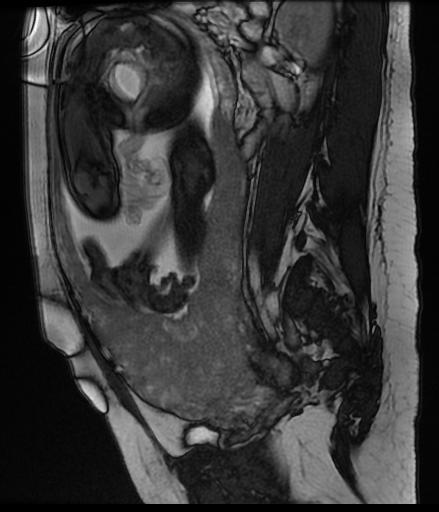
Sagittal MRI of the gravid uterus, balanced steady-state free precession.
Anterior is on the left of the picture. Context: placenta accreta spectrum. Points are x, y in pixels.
Maternal kidney: (305, 39).
Maternal bowel: (302, 88).
Fetal limb: (73, 118) and (133, 287).
Paraspinal muscle: (343, 181).
Umbilical cord: (137, 183).
Amniotic fluid: (112, 237).
Placenta: (221, 238).
Subcutaneous fat: (375, 464).